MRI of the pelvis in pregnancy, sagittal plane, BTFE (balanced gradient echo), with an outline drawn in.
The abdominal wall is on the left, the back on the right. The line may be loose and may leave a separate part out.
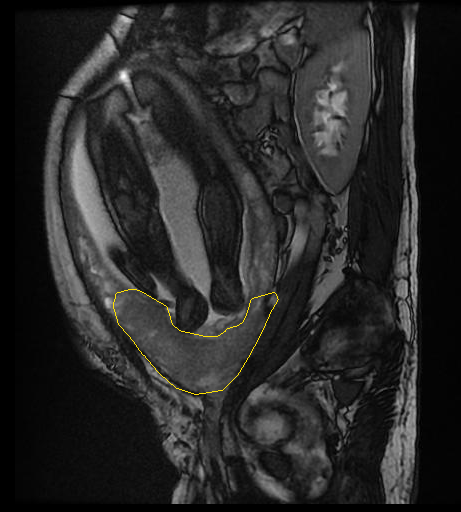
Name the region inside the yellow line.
The placenta accreta region of interest. It takes up about 3% of the picture's area. It spans about 20% of the picture's height.